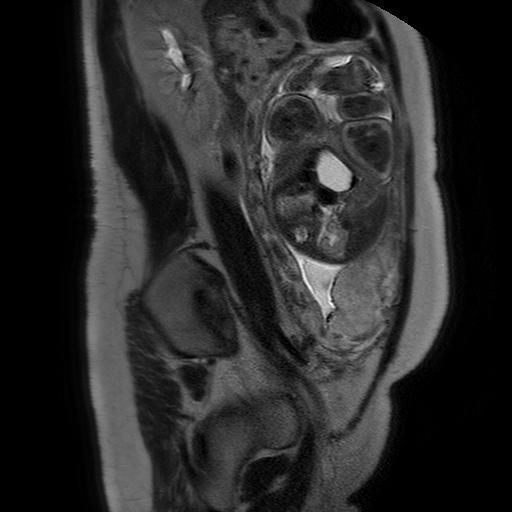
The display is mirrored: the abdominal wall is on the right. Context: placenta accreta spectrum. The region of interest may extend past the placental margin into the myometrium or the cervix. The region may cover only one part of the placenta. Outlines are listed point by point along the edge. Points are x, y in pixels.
Sagittal MRI of the gravid uterus.
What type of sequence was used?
Single-shot turbo spin echo (ssh-TSE).
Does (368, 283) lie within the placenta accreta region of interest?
Yes, it lies within the region.
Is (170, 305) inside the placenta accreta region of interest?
No, it lies outside the region.
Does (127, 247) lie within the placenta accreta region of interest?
No, it is outside.
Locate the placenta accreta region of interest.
Placenta accreta region of interest: outline 395,204 375,244 337,279 335,308 326,326 289,255 268,232 264,237 270,270 292,318 322,360 351,363 366,353 384,326 395,299 400,263 401,224.